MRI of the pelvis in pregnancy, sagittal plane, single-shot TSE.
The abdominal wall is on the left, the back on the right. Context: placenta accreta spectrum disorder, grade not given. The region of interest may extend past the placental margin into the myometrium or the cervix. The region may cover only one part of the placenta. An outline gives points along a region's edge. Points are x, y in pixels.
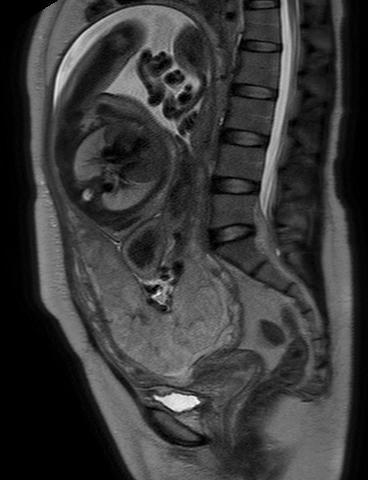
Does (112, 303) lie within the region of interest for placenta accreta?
Yes, it is inside.
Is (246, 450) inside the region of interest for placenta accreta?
No, it lies outside the region.
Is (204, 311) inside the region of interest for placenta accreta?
Yes, it is inside.
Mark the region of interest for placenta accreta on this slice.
Region of interest for placenta accreta: outline 210,89 205,244 237,285 242,310 237,343 213,355 249,350 262,360 262,371 240,391 216,399 173,386 143,386 107,354 73,280 52,172 52,167 83,224 106,237 153,306 169,312 185,267 201,175 191,137.